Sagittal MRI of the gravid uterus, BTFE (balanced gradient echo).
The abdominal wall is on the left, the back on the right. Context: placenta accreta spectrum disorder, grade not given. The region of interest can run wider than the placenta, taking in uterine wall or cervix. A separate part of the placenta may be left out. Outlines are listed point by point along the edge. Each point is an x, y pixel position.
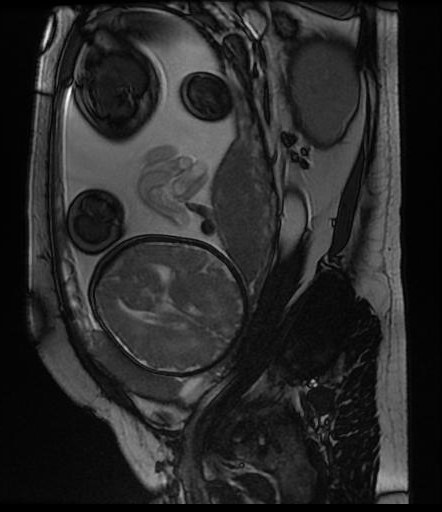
Region of interest for placenta accreta: outline 252,100 274,172 275,239 263,290 223,374 194,405 187,396 167,400 134,392 112,377 95,357 88,344 94,333 142,368 167,378 192,378 224,357 242,328 248,299 245,275 222,237 210,192 216,167.
From top to bottom the region covers roughly 60% of the picture.